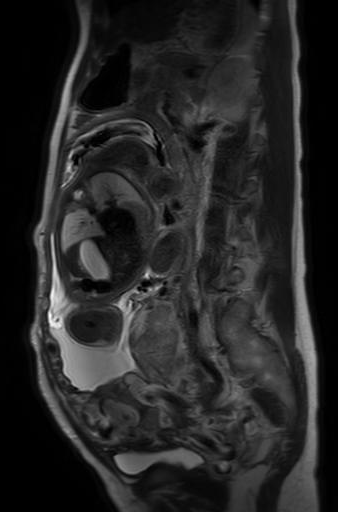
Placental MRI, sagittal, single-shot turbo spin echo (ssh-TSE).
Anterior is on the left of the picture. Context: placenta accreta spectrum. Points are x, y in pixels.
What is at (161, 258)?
Fetal limb.
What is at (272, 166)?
Paraspinal muscle.
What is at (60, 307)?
Amniotic fluid.
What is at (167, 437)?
Placenta.
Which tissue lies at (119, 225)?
Fetal trunk.